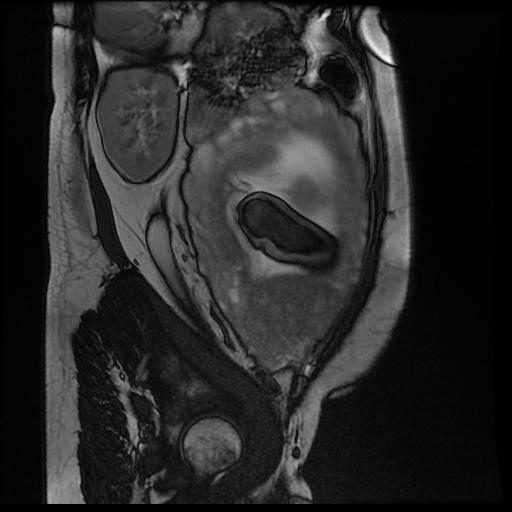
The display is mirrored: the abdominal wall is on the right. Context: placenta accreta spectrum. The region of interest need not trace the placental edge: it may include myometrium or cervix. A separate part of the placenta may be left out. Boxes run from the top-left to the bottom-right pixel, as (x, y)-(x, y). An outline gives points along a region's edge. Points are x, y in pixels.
MRI of the pelvis in pregnancy, sagittal plane, balanced turbo field echo, slices from one side toward the other.
Image 1: placenta accreta region of interest, outline (212, 156) (193, 162) (183, 177) (202, 277) (263, 366) (285, 363) (316, 338) (339, 289) (319, 278) (289, 275) (254, 282) (223, 224).
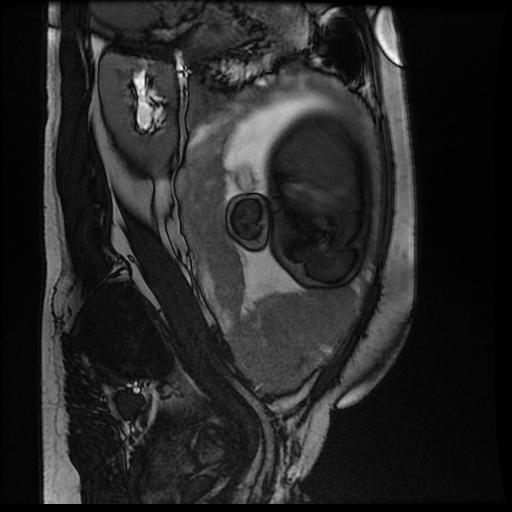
Image 2: region of interest, outline (236, 113) (198, 128) (188, 144) (178, 170) (178, 212) (196, 283) (238, 372) (253, 389) (293, 393) (337, 341) (353, 308) (351, 290) (259, 297) (240, 314) (243, 263) (224, 215) (223, 150).
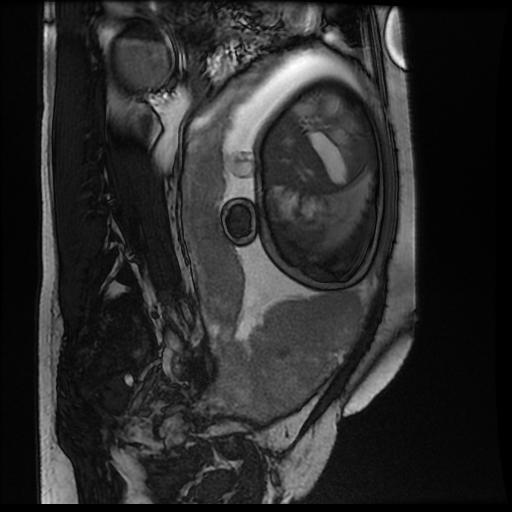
Image 3: region of interest, outline (222, 119) (181, 140) (182, 240) (216, 378) (200, 405) (207, 416) (263, 423) (296, 411) (338, 367) (367, 307) (356, 291) (275, 303) (243, 352) (235, 333) (242, 277) (218, 209) (224, 192).
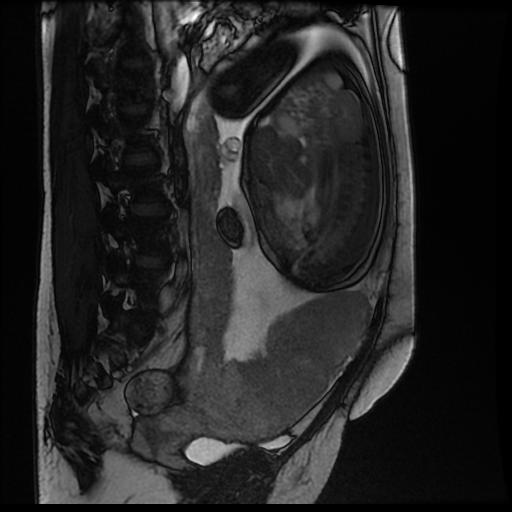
Image 4: region of interest, outline (203, 94) (186, 123) (195, 275) (185, 379) (170, 409) (142, 420) (154, 449) (171, 449) (192, 436) (239, 444) (280, 436) (332, 386) (370, 310) (363, 291) (327, 294) (274, 323) (259, 362) (226, 362) (231, 261) (213, 221) (221, 146).
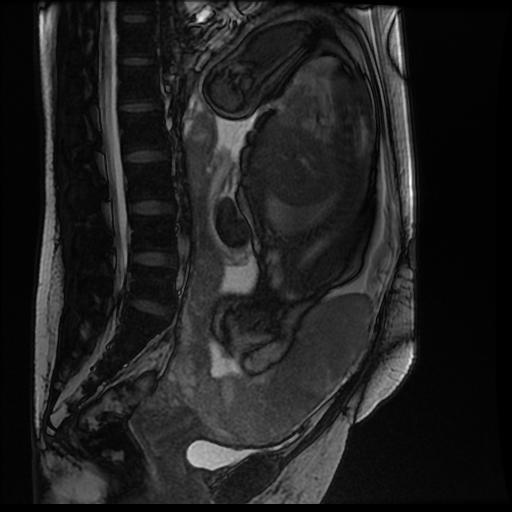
Image 5: region of interest, outline (208, 112) (186, 146) (193, 246) (173, 355) (135, 421) (156, 456) (193, 440) (235, 448) (283, 440) (353, 365) (372, 316) (370, 297) (341, 296) (304, 319) (286, 356) (262, 374) (216, 376) (209, 341) (222, 277) (205, 215) (216, 127).
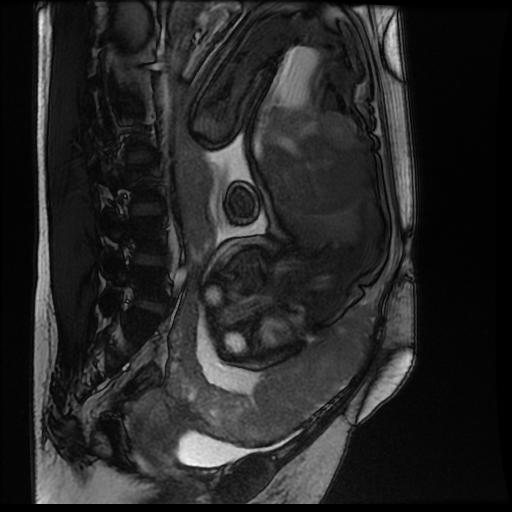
Image 6: region of interest, outline (170, 80) (170, 158) (173, 207) (181, 241) (181, 303) (161, 379) (133, 402) (135, 443) (153, 456) (191, 430) (241, 445) (273, 443) (311, 418) (342, 389) (370, 339) (377, 303) (359, 307) (295, 356) (269, 370) (247, 394) (231, 392) (205, 378) (195, 350) (197, 293) (217, 238) (210, 222) (207, 168).
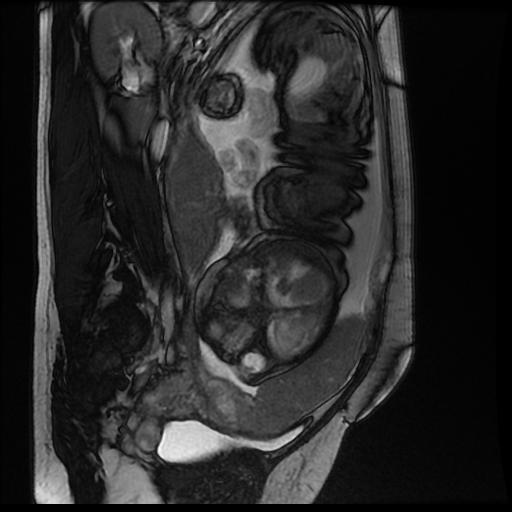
Image 7: region of interest, outline (191, 118) (164, 151) (170, 238) (182, 269) (179, 349) (185, 375) (210, 417) (235, 434) (269, 437) (345, 384) (364, 349) (367, 323) (357, 314) (333, 325) (303, 362) (260, 385) (253, 397) (210, 376) (191, 327) (192, 289) (221, 227) (223, 192) (212, 145).
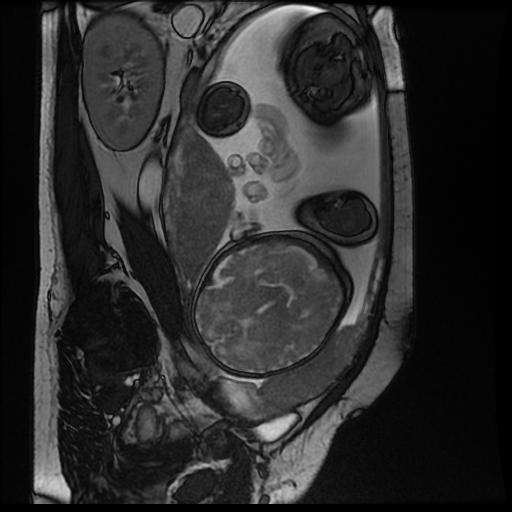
Image 8: region of interest, outline (191, 125) (177, 133) (160, 210) (178, 307) (193, 368) (211, 399) (235, 417) (254, 422) (312, 398) (341, 372) (358, 341) (358, 323) (314, 360) (260, 387) (232, 380) (213, 369) (191, 301) (202, 266) (226, 223) (231, 185) (222, 158).
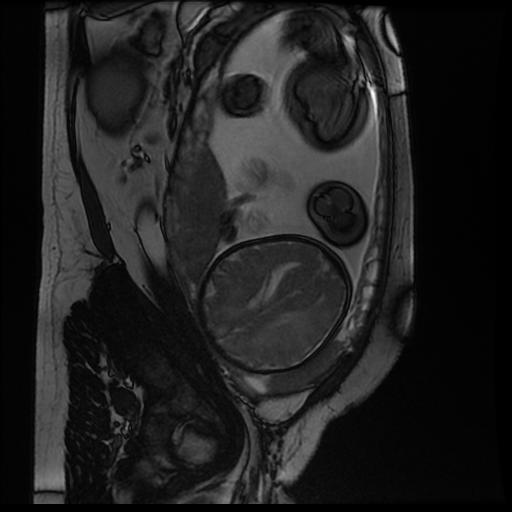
Image 9: region of interest, box (165, 128)-(224, 284).